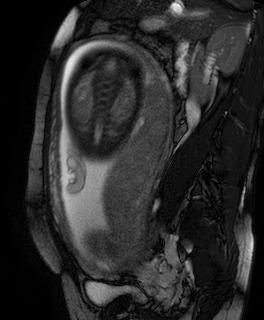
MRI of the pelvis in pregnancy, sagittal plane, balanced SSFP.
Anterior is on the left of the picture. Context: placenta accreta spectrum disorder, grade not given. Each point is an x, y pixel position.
Position of the maternal bowel: (123, 22) and (191, 30).
Position of the maternal kidney: (225, 42).
Position of the fetal trunk: (83, 107) and (86, 142).
Position of the placenta: (140, 145) and (130, 263).
Position of the umbilical cord: (77, 184).
Position of the pubic bone: (127, 301).